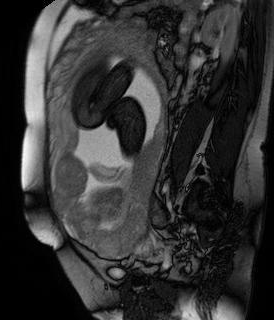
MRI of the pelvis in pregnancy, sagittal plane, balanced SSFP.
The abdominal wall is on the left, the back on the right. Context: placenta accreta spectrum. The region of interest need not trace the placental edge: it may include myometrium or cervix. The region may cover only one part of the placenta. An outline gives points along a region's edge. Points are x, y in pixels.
The placenta accreta region of interest fills about 7% of the picture.
Placenta accreta region of interest: outline 167,112 164,143 151,187 144,243 128,256 101,258 94,250 70,236 53,204 53,167 57,157 67,147 84,164 84,191 71,198 82,203 85,214 94,218 97,230 112,231 130,211 134,164.